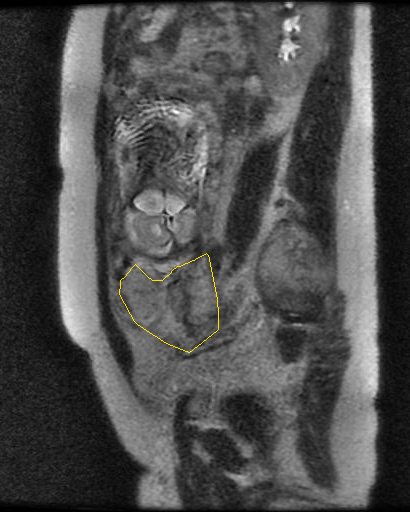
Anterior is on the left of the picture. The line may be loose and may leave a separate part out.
MRI of the pelvis in pregnancy, sagittal plane, single-shot turbo spin echo, with an outline drawn in.
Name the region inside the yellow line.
The region of interest for placenta accreta. It takes up about 3% of the picture's area.